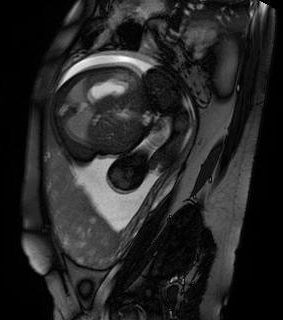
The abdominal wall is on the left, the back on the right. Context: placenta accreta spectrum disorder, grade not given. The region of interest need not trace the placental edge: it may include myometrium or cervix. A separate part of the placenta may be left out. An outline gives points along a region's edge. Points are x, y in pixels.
Sagittal MRI of a pregnant patient, BTFE (balanced gradient echo).
- At its thickest the placenta accreta region of interest measures about 35% of its long extent.
Position of the placenta accreta region of interest: outline (49, 128) (70, 172) (72, 187) (84, 191) (91, 209) (106, 226) (119, 233) (130, 221) (137, 221) (132, 239) (109, 266) (99, 269) (77, 263) (54, 232) (45, 201) (44, 157).